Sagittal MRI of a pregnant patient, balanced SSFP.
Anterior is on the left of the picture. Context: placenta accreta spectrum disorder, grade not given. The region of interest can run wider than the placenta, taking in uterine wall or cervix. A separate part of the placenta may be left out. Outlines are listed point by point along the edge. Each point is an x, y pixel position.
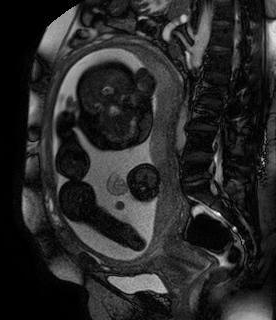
From top to bottom the region of interest for placenta accreta covers roughly 80% of the picture. It fills about 8% of the picture.
{"region of interest for placenta accreta": "outline (129, 36) (150, 43) (164, 55) (179, 72) (184, 89) (175, 131) (176, 170) (187, 204) (183, 236) (213, 260) (213, 267) (203, 278) (188, 287) (174, 285) (151, 262) (160, 192) (151, 146) (158, 103) (157, 75) (135, 52) (112, 43)"}